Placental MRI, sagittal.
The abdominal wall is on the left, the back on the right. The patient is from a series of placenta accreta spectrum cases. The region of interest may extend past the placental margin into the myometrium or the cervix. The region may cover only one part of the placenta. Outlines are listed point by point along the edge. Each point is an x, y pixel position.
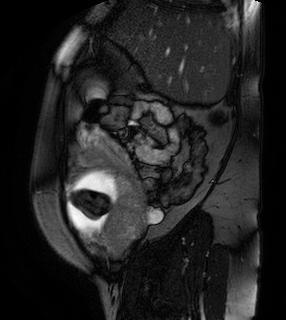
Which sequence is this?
BTFE (balanced gradient echo).
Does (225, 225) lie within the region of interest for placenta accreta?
No, it lies outside the region.
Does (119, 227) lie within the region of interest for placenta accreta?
Yes.
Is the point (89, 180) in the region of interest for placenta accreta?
No.
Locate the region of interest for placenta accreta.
Region of interest for placenta accreta: outline (122, 167) (139, 181) (144, 227) (125, 255) (108, 257) (95, 253) (87, 246) (82, 229) (104, 232) (118, 202) (118, 177).